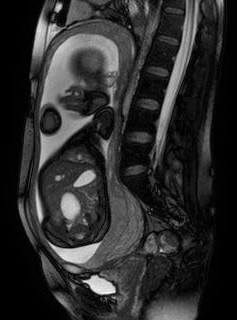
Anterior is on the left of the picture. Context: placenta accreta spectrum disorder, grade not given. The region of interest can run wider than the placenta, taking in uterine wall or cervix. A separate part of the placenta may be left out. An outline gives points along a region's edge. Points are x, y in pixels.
Sagittal MRI of a pregnant patient, balanced SSFP.
Region of interest for placenta accreta: outline 87,19 108,19 118,24 132,33 137,45 134,64 124,88 116,148 117,175 140,204 145,230 132,253 142,254 142,265 128,286 90,269 88,271 82,266 91,262 107,239 113,224 107,157 116,125 120,63 117,44 105,34 74,32 58,45 48,61 44,75 43,62 51,41 75,22.
- The region takes up about 8% of the picture's area.